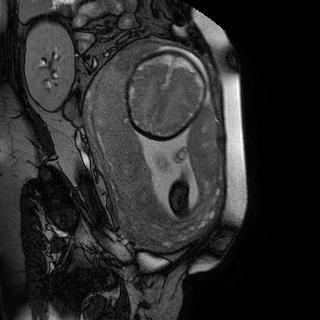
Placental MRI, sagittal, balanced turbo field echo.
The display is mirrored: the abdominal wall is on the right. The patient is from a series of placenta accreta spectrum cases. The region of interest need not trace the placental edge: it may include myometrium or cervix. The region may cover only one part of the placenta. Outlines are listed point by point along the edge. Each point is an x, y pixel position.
The region of interest for placenta accreta fills about 13% of the picture. From top to bottom the region covers roughly 70% of the picture.
Region of interest for placenta accreta: outline 143,38 123,48 95,74 83,100 84,125 96,167 106,183 116,225 131,245 162,254 177,251 199,238 218,219 224,194 224,147 219,129 204,112 189,132 199,203 188,217 177,220 166,213 155,197 142,148 123,115 128,69 157,46.